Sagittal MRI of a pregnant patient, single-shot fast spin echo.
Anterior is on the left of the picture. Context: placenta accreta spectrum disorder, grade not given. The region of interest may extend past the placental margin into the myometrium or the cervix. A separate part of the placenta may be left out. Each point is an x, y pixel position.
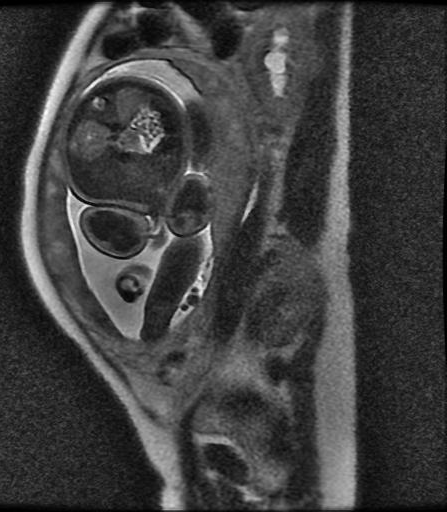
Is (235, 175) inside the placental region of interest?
Yes.
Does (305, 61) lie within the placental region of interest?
No, it is outside.